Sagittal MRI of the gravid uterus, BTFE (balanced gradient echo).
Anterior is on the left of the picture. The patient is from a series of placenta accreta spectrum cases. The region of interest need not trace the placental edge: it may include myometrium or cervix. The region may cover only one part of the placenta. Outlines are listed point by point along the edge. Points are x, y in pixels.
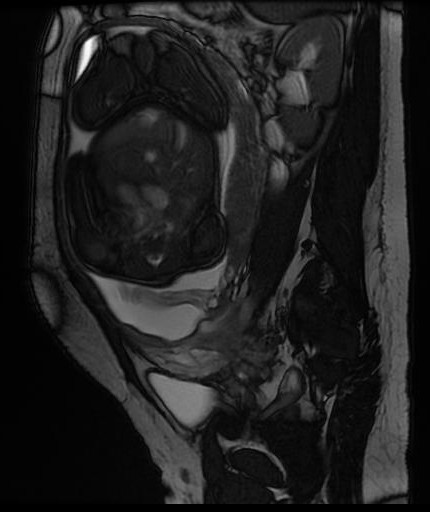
The placental region of interest spans about 60% of the picture's height.
Position of the placental region of interest: outline 220,61 225,61 251,92 264,145 262,201 247,265 251,310 239,357 222,371 188,377 138,352 122,325 167,343 179,342 213,309 228,259 228,174 236,139 229,105 213,75 213,63.